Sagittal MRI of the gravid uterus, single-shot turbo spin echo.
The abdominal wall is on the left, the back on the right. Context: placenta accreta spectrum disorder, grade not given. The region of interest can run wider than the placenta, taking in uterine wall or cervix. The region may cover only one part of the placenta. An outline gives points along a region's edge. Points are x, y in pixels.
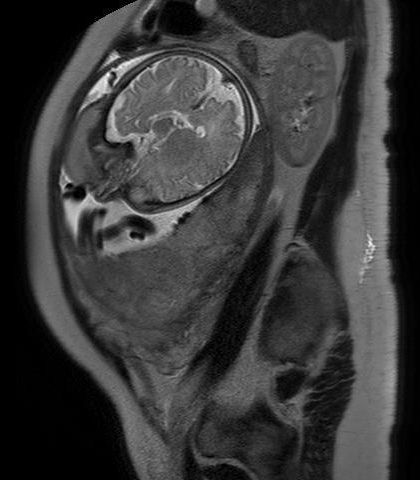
- The placental region of interest is at most about 40% as thick as it is long.
Position of the placental region of interest: outline 266,130 268,190 225,283 196,321 173,345 145,348 105,333 77,299 66,256 107,258 165,241 240,172.